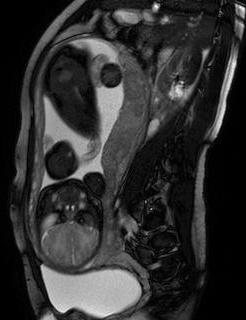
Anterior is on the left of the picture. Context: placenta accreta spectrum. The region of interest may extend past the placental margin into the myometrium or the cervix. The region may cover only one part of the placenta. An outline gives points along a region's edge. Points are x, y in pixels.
Placental MRI, sagittal, BTFE (balanced gradient echo).
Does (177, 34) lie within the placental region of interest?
No, it lies outside the region.
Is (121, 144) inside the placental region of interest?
Yes, it is inside.
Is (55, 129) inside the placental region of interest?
No.
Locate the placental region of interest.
Placental region of interest: outline (122, 45) (138, 60) (146, 76) (149, 93) (147, 123) (145, 137) (123, 178) (113, 205) (119, 239) (115, 253) (105, 262) (93, 266) (102, 246) (105, 229) (103, 200) (107, 183) (102, 163) (103, 149) (118, 122) (123, 102) (124, 73) (118, 59).